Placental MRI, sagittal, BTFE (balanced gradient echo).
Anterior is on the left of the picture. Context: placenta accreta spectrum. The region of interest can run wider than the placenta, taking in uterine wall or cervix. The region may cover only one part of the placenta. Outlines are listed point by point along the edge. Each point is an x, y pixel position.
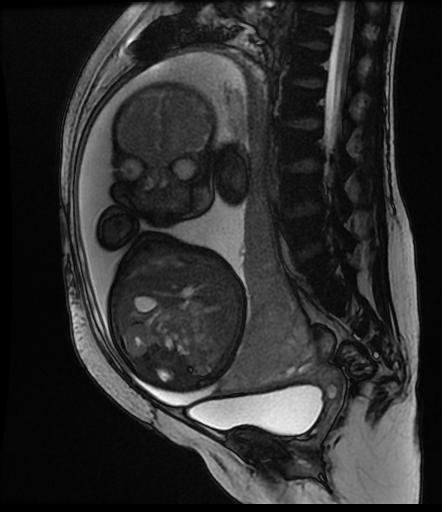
From top to bottom the placental region of interest covers roughly 65% of the picture. At its thickest the region measures about 20% of its long extent.
Position of the placental region of interest: outline (251, 80) (265, 92) (267, 98) (264, 121) (265, 180) (286, 279) (313, 343) (323, 357) (345, 376) (346, 392) (341, 402) (331, 403) (320, 384) (305, 380) (297, 385) (284, 385) (272, 390) (218, 393) (240, 354) (248, 331) (252, 307) (246, 278) (246, 225) (252, 153).